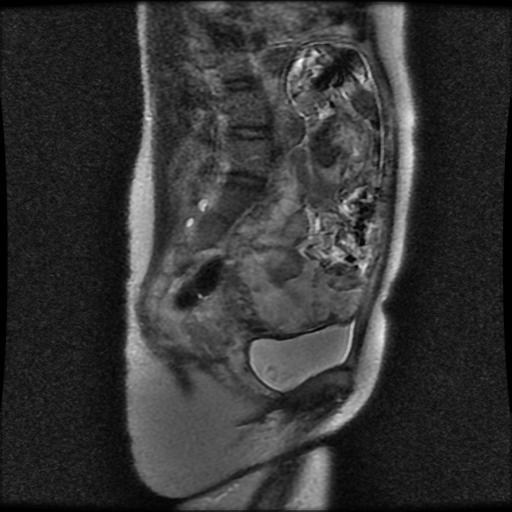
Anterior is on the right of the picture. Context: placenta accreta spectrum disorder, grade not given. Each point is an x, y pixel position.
Sagittal MRI of a pregnant patient, single-shot turbo spin echo (ssh-TSE).
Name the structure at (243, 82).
Maternal vertebral body.
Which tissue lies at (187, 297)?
Rectum or sigmoid colon.
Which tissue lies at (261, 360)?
Maternal bladder.
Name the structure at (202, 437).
Subcutaneous fat.
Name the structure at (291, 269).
Placenta.